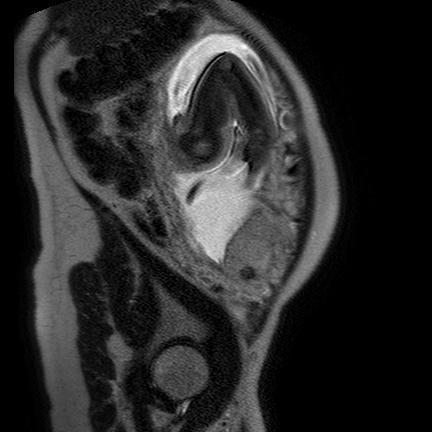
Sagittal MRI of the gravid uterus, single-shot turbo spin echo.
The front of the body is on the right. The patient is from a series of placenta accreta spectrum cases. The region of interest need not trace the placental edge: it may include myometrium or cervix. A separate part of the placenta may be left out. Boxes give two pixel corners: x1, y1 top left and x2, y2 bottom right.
Position of the placental region of interest: box x1=224 y1=209 x2=299 y2=299.
From top to bottom the region covers roughly 20% of the picture. At its thickest the region measures about 75% of its long extent.